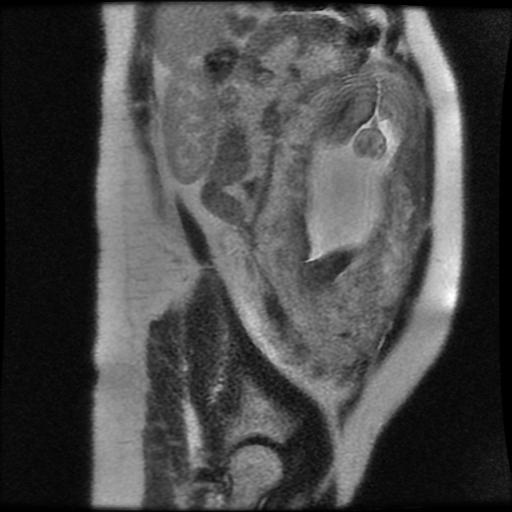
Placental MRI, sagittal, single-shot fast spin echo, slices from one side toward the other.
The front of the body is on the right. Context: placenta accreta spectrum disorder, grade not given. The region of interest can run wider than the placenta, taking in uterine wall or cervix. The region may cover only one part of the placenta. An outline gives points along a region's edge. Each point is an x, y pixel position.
Image 1: placental region of interest, outline 319,78 282,126 254,241 285,310 292,354 332,378 360,361 410,283 421,238 421,142 412,132 394,160 386,215 361,261 337,284 306,291 299,274 306,239 298,198 305,147 330,97.
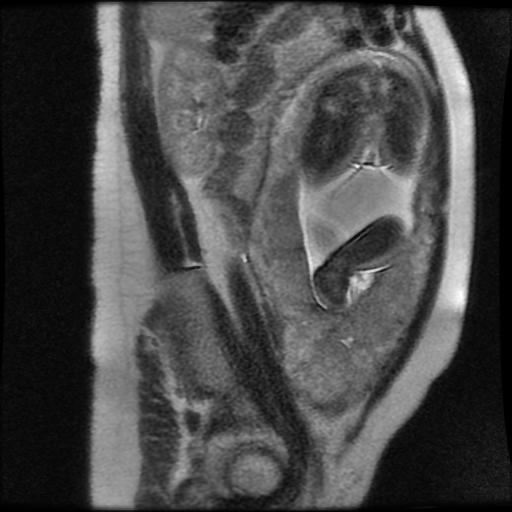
Image 2: region of interest, outline 308,74 276,111 253,201 249,249 294,395 321,414 333,414 355,406 402,347 430,281 438,204 430,161 414,231 393,264 348,315 321,315 310,303 293,192.
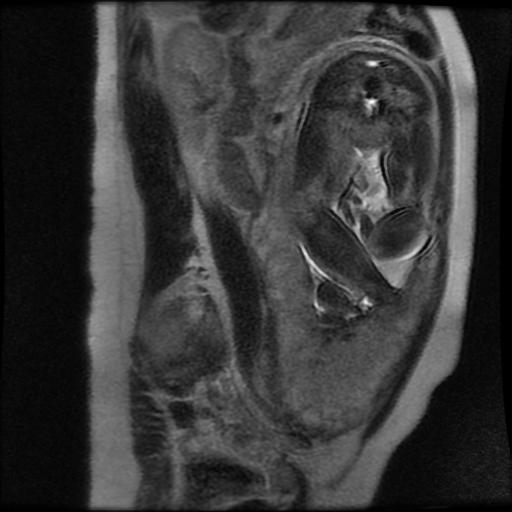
Image 3: region of interest, outline 289,148 271,168 253,228 273,397 290,428 342,429 387,392 432,300 437,246 384,307 347,319 319,317 314,278 286,216.
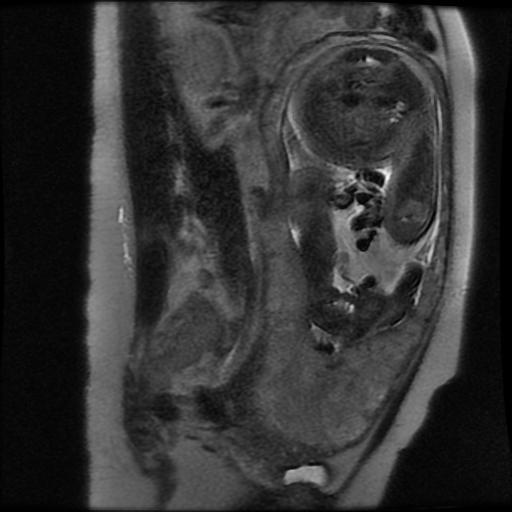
Image 4: region of interest, outline 281,143 271,161 265,314 248,398 233,431 243,454 273,461 343,451 364,432 405,370 438,293 431,264 409,317 334,356 314,354 302,265 284,219.
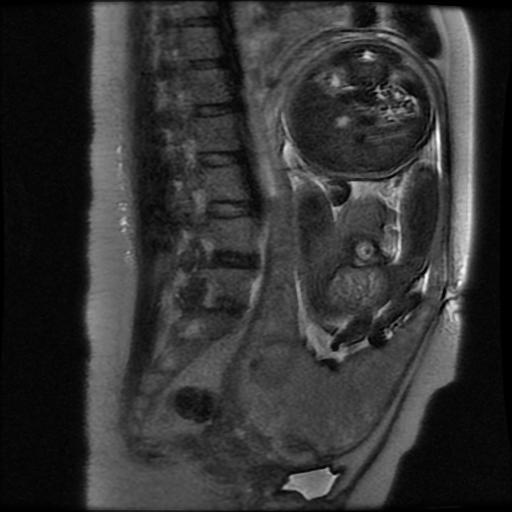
Image 5: region of interest, outline 277,170 268,280 210,433 217,458 244,473 332,459 360,441 389,403 436,315 429,301 392,341 338,364 317,361 298,337 292,219 286,181.
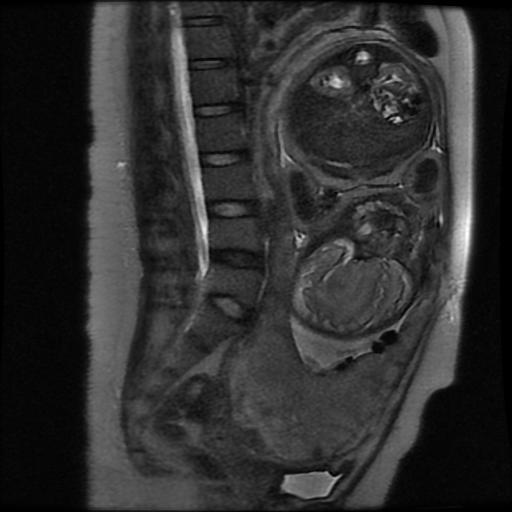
Image 6: region of interest, outline 273,193 271,250 260,315 221,362 217,383 209,395 210,455 241,470 260,462 302,467 342,455 361,440 383,410 431,311 430,296 413,310 393,344 362,355 353,367 317,377 300,362 291,340 288,304 294,262 289,247 290,223 281,199.
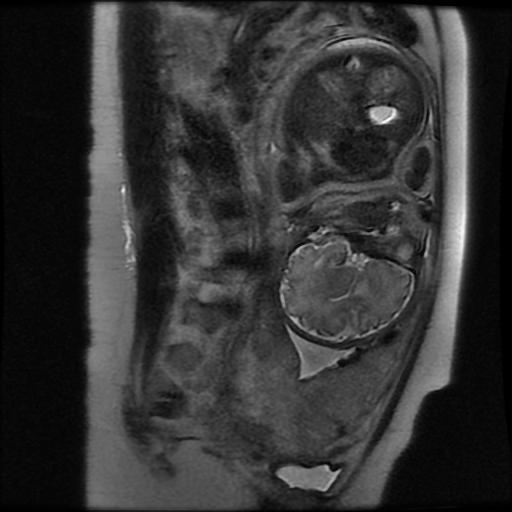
Image 7: region of interest, outline 275,204 269,209 259,287 229,342 222,391 207,436 223,452 260,459 316,459 358,442 376,422 389,384 419,325 424,292 407,321 372,353 355,357 333,373 299,382 298,360 273,308 273,276 282,246 282,212.
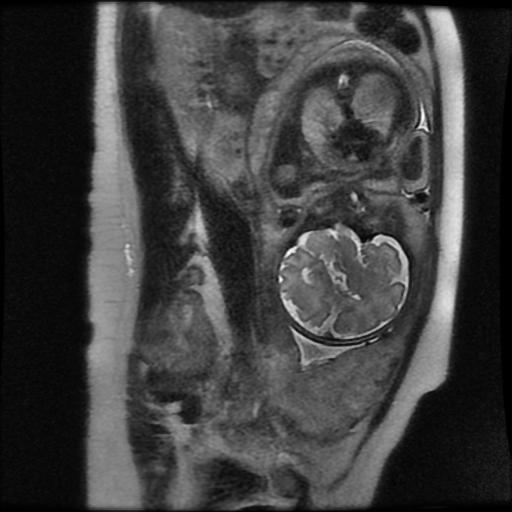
Image 8: region of interest, outline 264,188 257,211 258,386 268,421 296,444 310,446 348,431 375,404 394,373 412,313 369,346 302,371 266,288 276,223.
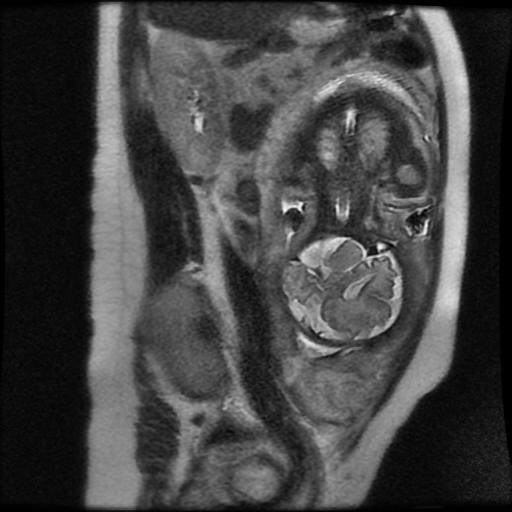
Image 9: region of interest, outline 271,190 260,193 260,242 274,371 312,419 344,424 380,397 424,313 432,245 403,243 408,302 395,334 365,349 306,359 295,350 272,290 283,230 278,195.